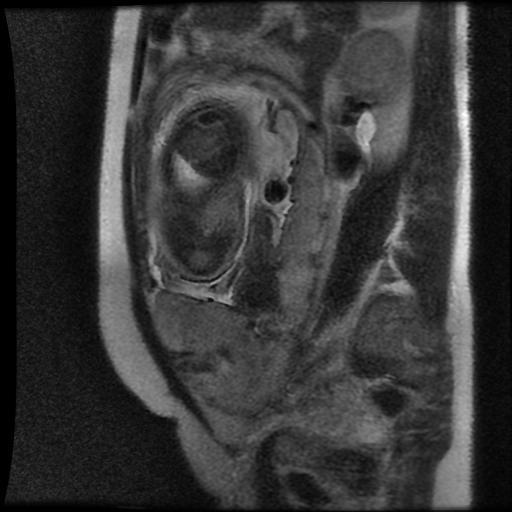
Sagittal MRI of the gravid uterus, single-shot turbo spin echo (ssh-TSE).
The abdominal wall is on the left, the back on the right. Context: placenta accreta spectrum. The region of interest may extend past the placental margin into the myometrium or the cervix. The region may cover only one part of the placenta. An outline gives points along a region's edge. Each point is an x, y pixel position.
Position of the placental region of interest: outline 305,131 317,140 328,162 332,197 308,314 308,338 282,393 267,411 236,415 206,398 181,373 152,307 157,291 163,291 224,304 255,322 273,318 281,302 281,233 292,207 294,172.
Measurements: The region spans about 55% of the picture's height.